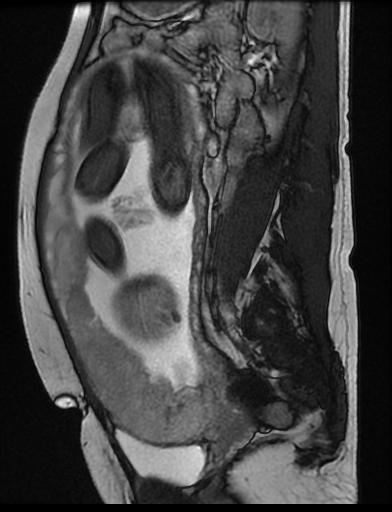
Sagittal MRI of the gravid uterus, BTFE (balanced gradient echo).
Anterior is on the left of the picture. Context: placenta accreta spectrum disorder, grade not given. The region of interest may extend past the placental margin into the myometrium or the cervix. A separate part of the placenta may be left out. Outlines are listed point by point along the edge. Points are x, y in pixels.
Position of the region of interest for placenta accreta: outline 77,235 81,235 86,255 84,284 89,302 113,337 143,360 144,380 156,386 161,379 173,385 176,394 204,386 203,351 223,360 224,401 241,411 250,426 229,452 217,456 198,443 159,445 141,439 116,424 104,409 77,364 53,283 61,251.
The region takes up about 7% of the picture's area. It spans about 45% of the picture's height.